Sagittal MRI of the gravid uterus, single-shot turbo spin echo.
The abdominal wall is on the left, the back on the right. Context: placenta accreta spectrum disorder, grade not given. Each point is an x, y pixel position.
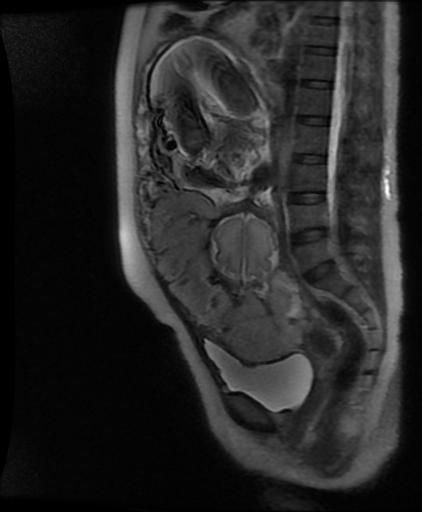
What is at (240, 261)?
Fetal brain.
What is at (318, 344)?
Cervix.
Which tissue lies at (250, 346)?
Placenta.
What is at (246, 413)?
Pubic bone.
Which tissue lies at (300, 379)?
Maternal bladder.